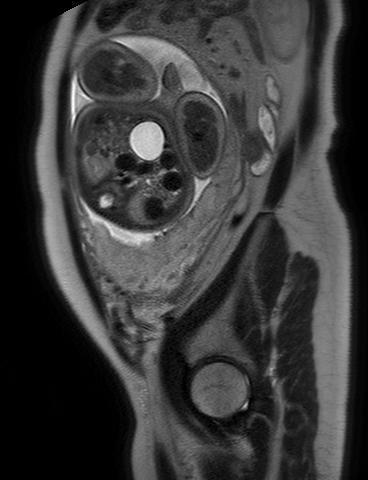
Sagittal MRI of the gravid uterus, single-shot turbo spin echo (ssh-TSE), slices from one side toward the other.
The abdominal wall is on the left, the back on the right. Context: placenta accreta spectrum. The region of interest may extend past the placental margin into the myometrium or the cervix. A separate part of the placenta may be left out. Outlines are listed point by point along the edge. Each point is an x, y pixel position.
Image 1: region of interest for placenta accreta, outline 229,113 241,142 244,190 194,273 180,311 160,338 123,338 115,330 84,256 78,193 95,227 111,243 132,254 145,253 186,221 214,186 227,156.
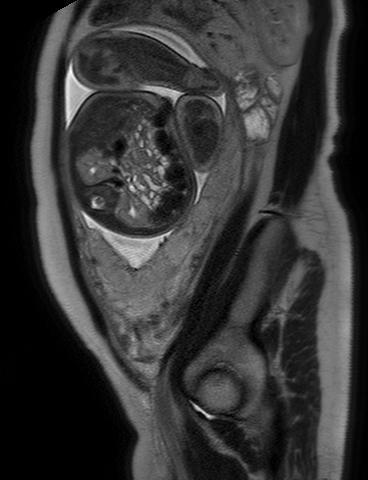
Image 2: region of interest, outline 229,90 244,139 239,193 218,224 186,298 159,337 162,354 156,362 127,361 115,352 113,333 93,297 78,256 79,221 88,239 94,240 131,277 145,271 193,214 217,174 224,151.
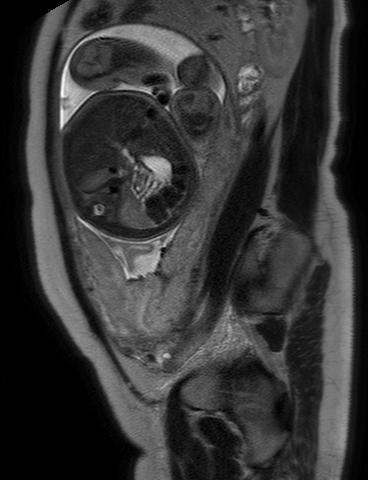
Image 3: region of interest, outline 229,90 241,149 191,298 191,320 178,340 180,364 170,374 152,371 118,350 103,327 78,276 63,207 77,213 131,286 147,284 168,258 220,158.
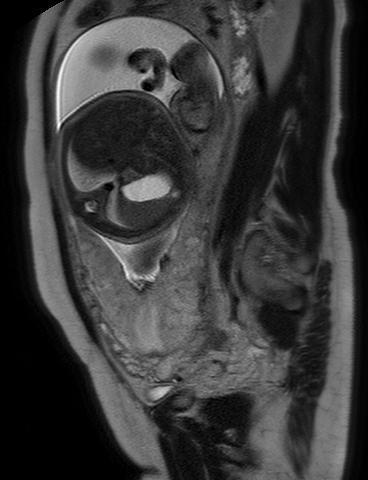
Image 4: region of interest, outline 225,91 232,126 210,220 216,333 206,358 181,377 155,382 114,358 92,319 76,282 64,218 68,212 100,237 129,286 142,292 153,286 187,215.
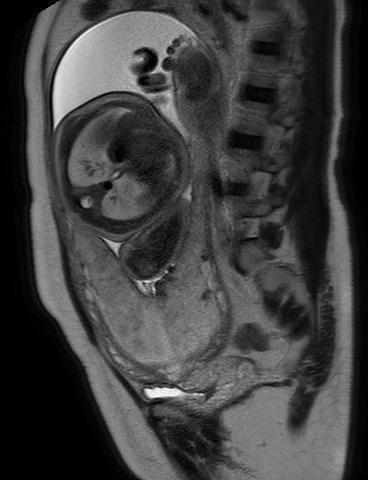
Image 5: region of interest, outline 196,135 208,146 211,252 223,287 226,327 219,350 186,379 161,385 119,369 103,345 70,267 58,206 106,244 137,294 160,297 189,229.
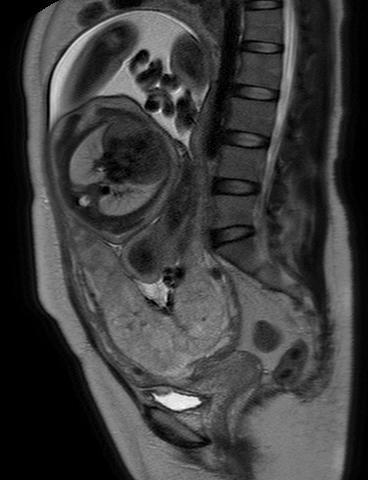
Image 6: region of interest, outline 214,84 207,131 207,245 234,285 240,317 235,341 206,357 199,372 236,350 259,363 258,378 210,394 162,383 146,388 131,383 100,343 76,283 62,210 110,249 143,299 158,311 171,309 197,208 199,165 191,144.
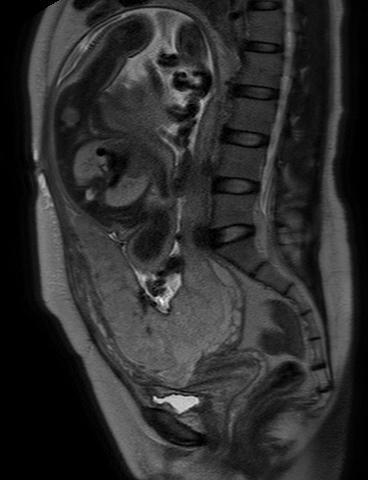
Image 7: region of interest, outline 215,94 218,111 202,179 203,247 234,275 243,298 241,329 235,344 206,358 247,348 264,357 265,374 251,397 243,400 154,383 136,384 107,354 86,318 57,196 65,210 84,218 109,238 132,269 143,297 156,310 169,313 184,282 182,204 189,198 199,131.
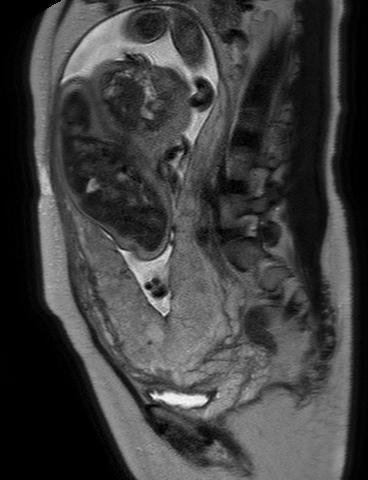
Image 8: region of interest, outline 222,81 227,105 207,203 211,233 245,299 241,328 219,379 189,387 143,382 111,352 87,305 74,274 64,196 112,241 145,301 167,318 180,198.
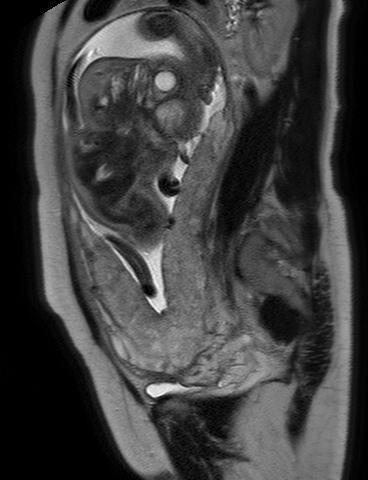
Image 9: region of interest, outline 227,107 234,134 206,227 218,282 236,323 218,348 172,378 146,377 114,353 69,236 69,206 163,318 169,302 163,266 167,229 188,165.
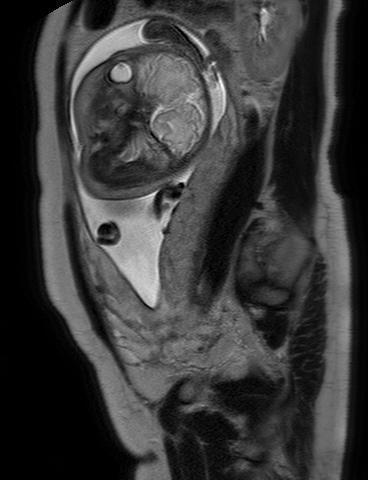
Image 10: region of interest, outline 232,99 240,148 200,246 193,334 177,363 134,366 119,350 102,312 87,293 78,251 81,217 90,236 127,284 153,310 162,300 161,256 168,225.
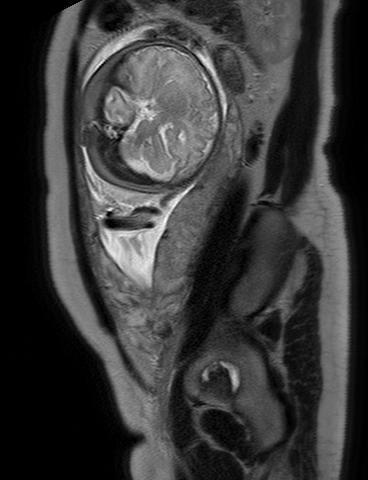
Image 11: region of interest, outline 232,99 242,127 240,163 197,256 173,332 156,354 139,349 117,324 100,291 79,199 78,145 86,200 103,247 128,281 152,296 153,268 163,234 174,208 209,168 226,139.
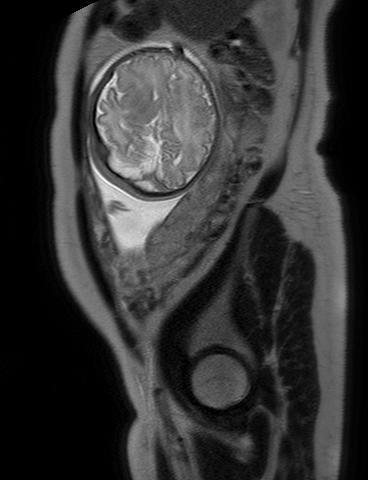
Image 12: region of interest, outline 224,121 235,157 214,209 187,251 156,266 147,254 152,235 210,168.